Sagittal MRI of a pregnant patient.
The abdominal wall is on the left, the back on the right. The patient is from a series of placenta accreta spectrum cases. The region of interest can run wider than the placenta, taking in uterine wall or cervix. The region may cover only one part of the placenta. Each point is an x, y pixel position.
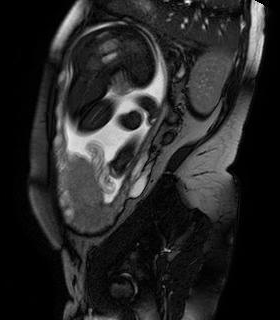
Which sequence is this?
Balanced SSFP.
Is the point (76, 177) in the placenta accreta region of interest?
Yes, it lies within the region.
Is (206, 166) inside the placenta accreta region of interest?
No, it lies outside the region.
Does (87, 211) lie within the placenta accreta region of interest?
Yes, it is inside.